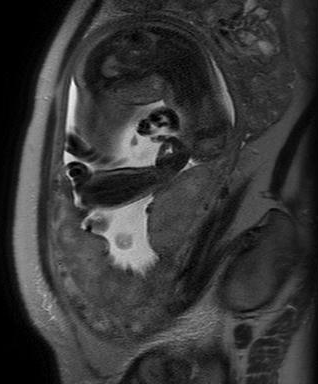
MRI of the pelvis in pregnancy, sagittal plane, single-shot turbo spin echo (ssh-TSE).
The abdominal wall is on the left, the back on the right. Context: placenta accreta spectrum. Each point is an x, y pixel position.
Fetal trunk: (176, 57).
Iliopsoas muscle: (256, 162).
Amniotic fluid: (127, 223).
Subcutaneous fat: (57, 322).